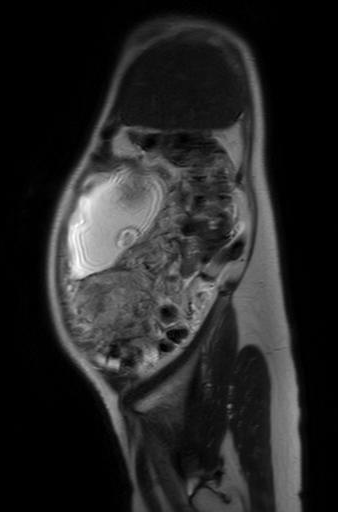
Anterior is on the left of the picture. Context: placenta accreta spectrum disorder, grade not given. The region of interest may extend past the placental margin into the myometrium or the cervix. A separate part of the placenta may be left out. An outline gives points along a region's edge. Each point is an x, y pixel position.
Sagittal MRI of a pregnant patient, single-shot turbo spin echo.
Position of the placental region of interest: outline 178,190 181,224 150,336 114,341 104,352 77,349 64,310 67,286 119,263.
Measurements: The region is at most about 40% as thick as it is long.